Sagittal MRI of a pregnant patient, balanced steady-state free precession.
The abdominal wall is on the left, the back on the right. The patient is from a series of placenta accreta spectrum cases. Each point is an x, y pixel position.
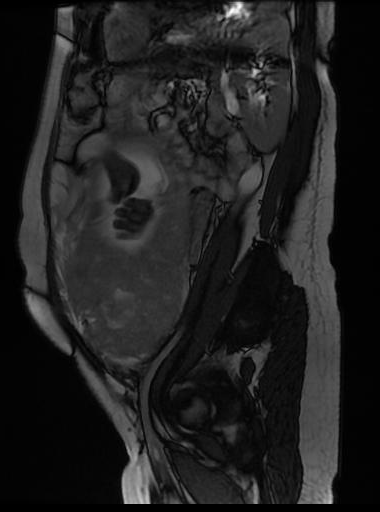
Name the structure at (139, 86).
Maternal bowel.
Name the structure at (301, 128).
Paraspinal muscle.
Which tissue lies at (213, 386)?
Femoral head.
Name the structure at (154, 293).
Placenta.
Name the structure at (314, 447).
Subcutaneous fat.